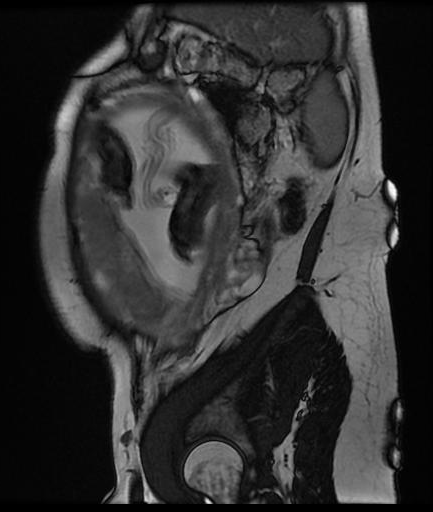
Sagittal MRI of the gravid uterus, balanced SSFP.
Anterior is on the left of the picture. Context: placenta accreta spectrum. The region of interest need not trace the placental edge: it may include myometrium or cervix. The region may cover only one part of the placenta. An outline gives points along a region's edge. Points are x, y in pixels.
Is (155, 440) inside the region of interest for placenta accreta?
No.
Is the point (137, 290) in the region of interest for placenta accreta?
Yes.
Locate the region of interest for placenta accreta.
Region of interest for placenta accreta: outline 83,179 110,206 159,283 188,301 198,293 208,269 223,198 234,206 232,237 221,278 198,322 178,337 129,331 110,302 86,259 80,211.